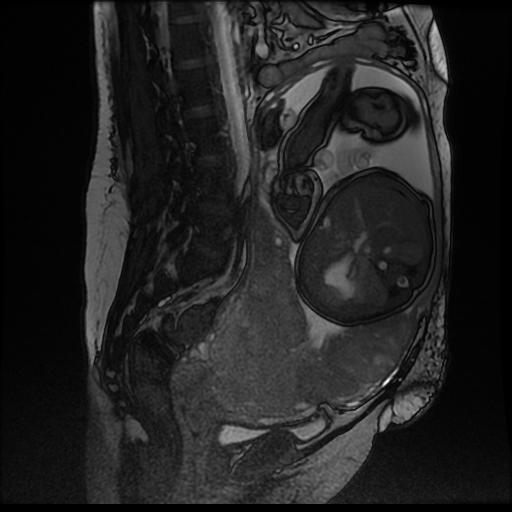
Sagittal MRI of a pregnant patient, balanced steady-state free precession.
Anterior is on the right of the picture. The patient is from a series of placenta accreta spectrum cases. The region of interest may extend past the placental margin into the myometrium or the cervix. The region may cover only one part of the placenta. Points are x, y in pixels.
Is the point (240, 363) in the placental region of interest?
Yes, it lies within the region.
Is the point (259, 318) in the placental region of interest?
Yes.
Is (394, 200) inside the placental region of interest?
No, it lies outside the region.